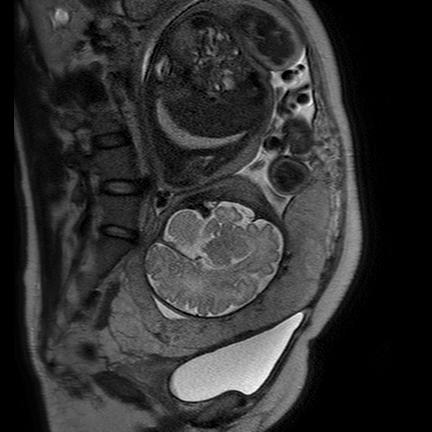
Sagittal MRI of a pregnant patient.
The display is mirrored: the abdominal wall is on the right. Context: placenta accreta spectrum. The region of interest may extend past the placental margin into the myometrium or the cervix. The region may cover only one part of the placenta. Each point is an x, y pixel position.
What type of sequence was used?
Single-shot TSE.
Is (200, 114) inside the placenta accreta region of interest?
No.
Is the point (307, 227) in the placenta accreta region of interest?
Yes, it lies within the region.